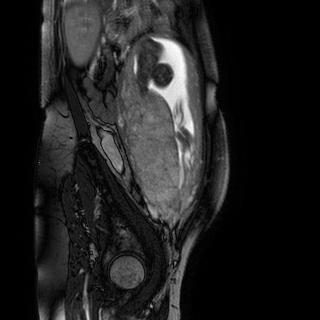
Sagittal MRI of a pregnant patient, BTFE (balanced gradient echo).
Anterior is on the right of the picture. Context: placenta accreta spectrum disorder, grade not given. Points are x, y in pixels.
Position of the amniotic fluid: (172, 54).
Position of the maternal bowel: (94, 108).
Position of the placenta: (161, 195).
Position of the gluteal muscle: (76, 282).
Position of the hip or thigh muscle: (107, 294).